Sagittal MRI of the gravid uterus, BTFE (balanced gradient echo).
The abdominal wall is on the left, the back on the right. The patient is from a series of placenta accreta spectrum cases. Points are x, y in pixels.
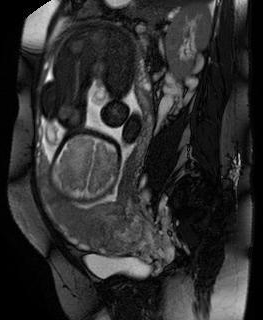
Position of the fetal trunk: (88, 57) and (119, 58).
Position of the fetal limb: (56, 94).
Position of the iliopsoas muscle: (160, 170).
Position of the subcutaneous fat: (227, 297).